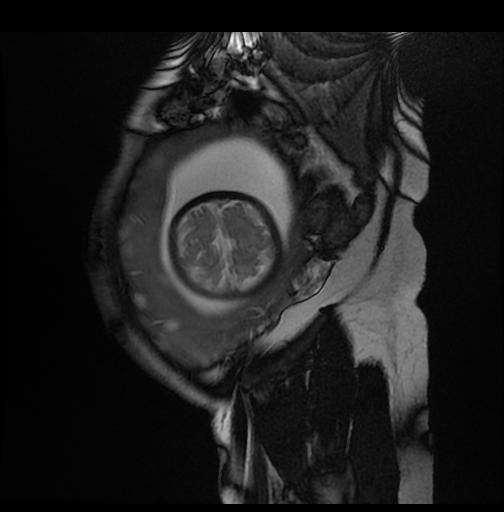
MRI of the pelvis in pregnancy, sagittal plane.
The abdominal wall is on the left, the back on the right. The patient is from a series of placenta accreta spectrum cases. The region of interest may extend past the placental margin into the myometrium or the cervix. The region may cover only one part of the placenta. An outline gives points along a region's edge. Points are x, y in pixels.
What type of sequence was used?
BTFE (balanced gradient echo).
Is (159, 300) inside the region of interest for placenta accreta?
Yes, it lies within the region.
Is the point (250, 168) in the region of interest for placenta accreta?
No, it is outside.
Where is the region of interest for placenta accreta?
Region of interest for placenta accreta: outline (208, 130) (220, 131) (164, 178) (159, 264) (199, 315) (228, 316) (248, 301) (270, 299) (257, 338) (199, 369) (180, 365) (156, 344) (137, 306) (121, 232) (127, 195) (147, 159) (169, 137).